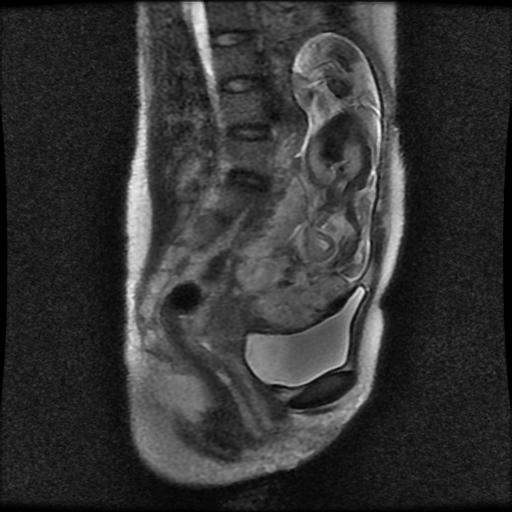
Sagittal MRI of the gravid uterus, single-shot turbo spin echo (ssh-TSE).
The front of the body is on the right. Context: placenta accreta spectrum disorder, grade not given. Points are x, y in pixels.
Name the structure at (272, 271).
Placenta.
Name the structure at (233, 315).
Cervix.
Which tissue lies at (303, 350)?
Maternal bladder.